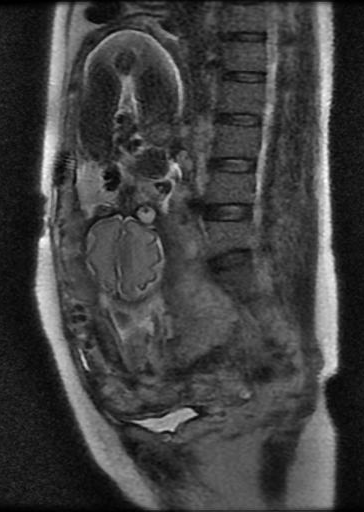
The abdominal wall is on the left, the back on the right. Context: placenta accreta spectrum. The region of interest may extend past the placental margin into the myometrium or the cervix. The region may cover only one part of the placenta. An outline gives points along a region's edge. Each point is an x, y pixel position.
MRI of the pelvis in pregnancy, sagittal plane, single-shot turbo spin echo.
- From top to bottom the region of interest for placenta accreta covers roughly 50% of the picture.
Region of interest for placenta accreta: outline 190,170 189,216 203,247 205,268 233,305 241,324 250,391 220,407 182,403 159,415 121,418 109,411 85,360 64,267 62,200 68,183 94,302 128,371 141,371 146,364 160,362 164,341 171,334 166,296 167,228 176,195.